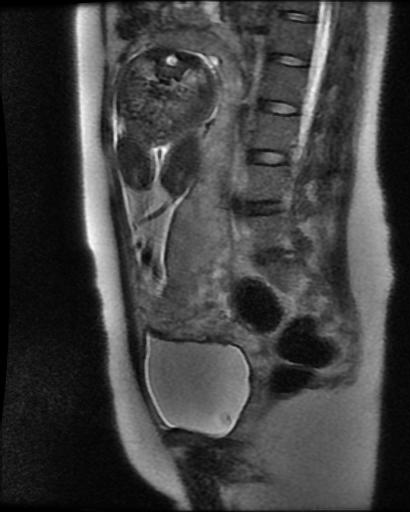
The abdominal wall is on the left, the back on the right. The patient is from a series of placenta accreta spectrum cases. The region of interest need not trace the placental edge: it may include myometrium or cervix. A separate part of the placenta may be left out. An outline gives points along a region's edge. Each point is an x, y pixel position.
Placental MRI, sagittal, single-shot TSE.
Placental region of interest: outline (173, 25) (209, 30) (229, 48) (243, 77) (228, 181) (230, 318) (228, 331) (217, 339) (155, 330) (167, 292) (173, 219) (202, 173) (202, 151) (222, 106) (220, 76) (209, 57) (192, 47) (154, 42) (157, 31).
Measurements: The region is at most about 20% as thick as it is long.